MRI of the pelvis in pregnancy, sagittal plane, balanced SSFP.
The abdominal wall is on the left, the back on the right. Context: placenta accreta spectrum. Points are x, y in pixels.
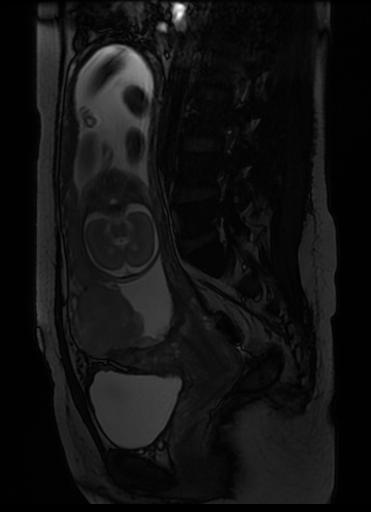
{"amniotic fluid": "(112, 117)", "maternal vertebral body": "(197, 217)", "placenta": "(100, 315)", "maternal bladder": "(150, 403)"}